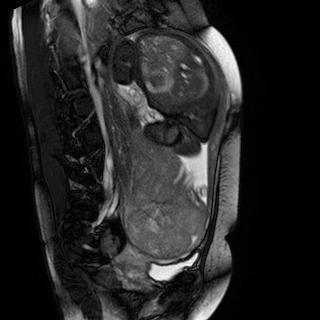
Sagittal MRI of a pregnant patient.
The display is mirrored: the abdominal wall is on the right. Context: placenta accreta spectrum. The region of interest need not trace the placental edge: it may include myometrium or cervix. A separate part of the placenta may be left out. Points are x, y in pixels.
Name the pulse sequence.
Balanced turbo field echo.
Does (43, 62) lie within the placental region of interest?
No.
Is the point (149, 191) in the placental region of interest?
Yes.
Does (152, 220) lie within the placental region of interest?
Yes, it lies within the region.